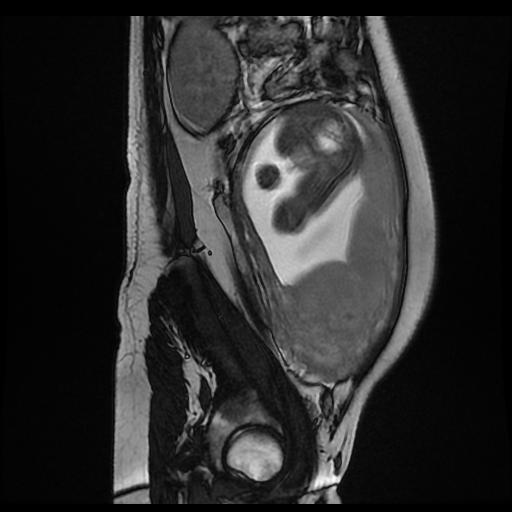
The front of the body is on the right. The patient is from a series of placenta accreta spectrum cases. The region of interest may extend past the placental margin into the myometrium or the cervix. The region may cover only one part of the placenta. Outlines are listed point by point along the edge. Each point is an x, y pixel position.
Placental MRI, sagittal, BTFE (balanced gradient echo).
{"placenta accreta region of interest": "outline 353,110 367,141 362,155 363,199 354,221 348,265 304,284 281,286 269,275 257,246 251,243 269,301 274,342 284,362 309,383 329,385 356,367 383,330 398,279 400,164 390,136 375,120"}
The region fills about 7% of the picture.